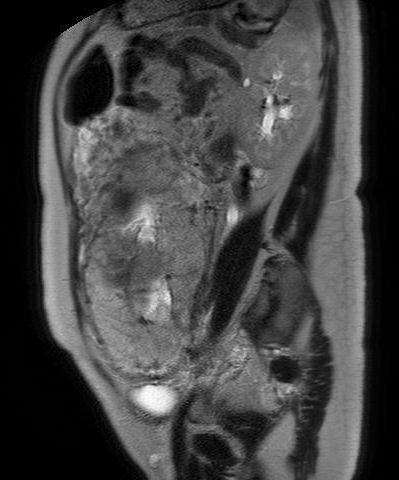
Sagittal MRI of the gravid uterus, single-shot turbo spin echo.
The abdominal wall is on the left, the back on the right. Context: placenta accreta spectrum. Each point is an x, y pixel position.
Position of the maternal bowel: (195, 92).
Position of the maternal liver: (241, 105).
Position of the placenta: (172, 149) and (119, 347).
Position of the paraspinal muscle: (303, 202).
Position of the subcutaneous fat: (334, 246).
Position of the gluteal muscle: (314, 404).